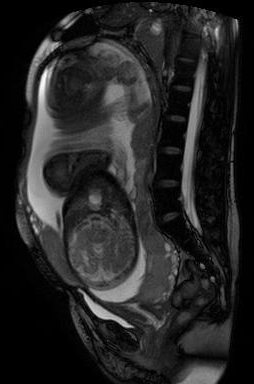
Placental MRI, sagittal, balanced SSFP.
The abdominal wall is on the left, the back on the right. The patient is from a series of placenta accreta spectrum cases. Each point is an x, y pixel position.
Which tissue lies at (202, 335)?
Gluteal muscle.
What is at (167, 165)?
Maternal vertebral body.
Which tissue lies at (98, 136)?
Umbilical cord.
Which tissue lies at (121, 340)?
Pubic bone.